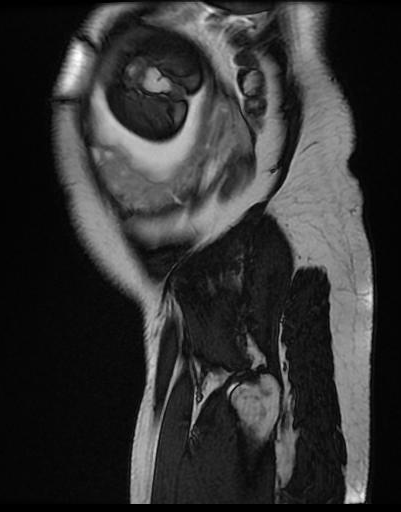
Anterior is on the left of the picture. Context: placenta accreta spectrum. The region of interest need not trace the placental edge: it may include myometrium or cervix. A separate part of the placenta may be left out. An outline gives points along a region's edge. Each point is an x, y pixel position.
MRI of the pelvis in pregnancy, sagittal plane, balanced steady-state free precession.
- From top to bottom the placental region of interest covers roughly 15% of the picture.
- It fills about 2% of the picture.
Position of the placental region of interest: outline 205,120 200,163 192,184 181,196 171,202 141,207 124,204 115,196 93,154 90,135 102,144 116,149 148,180 163,181 175,177 190,162.